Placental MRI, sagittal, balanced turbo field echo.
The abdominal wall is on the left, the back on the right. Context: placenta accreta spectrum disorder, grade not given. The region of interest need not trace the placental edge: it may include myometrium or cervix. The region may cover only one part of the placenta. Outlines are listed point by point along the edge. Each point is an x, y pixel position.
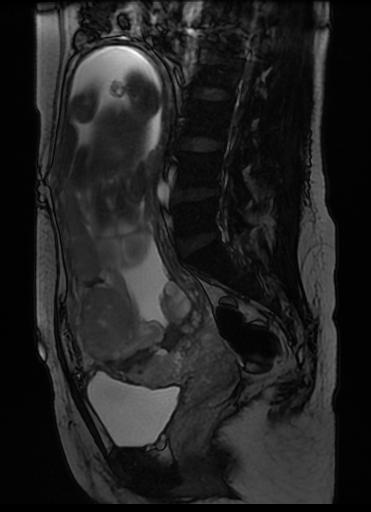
Position of the placental region of interest: outline 160,181 172,215 173,246 199,281 213,324 234,356 233,378 221,397 201,398 176,384 153,387 124,382 101,369 89,377 79,375 63,306 66,281 54,200 62,193 73,201 96,255 125,282 137,313 169,328 160,301 168,273 148,200.
The region takes up about 10% of the picture's area. From top to bottom the region covers roughly 40% of the picture.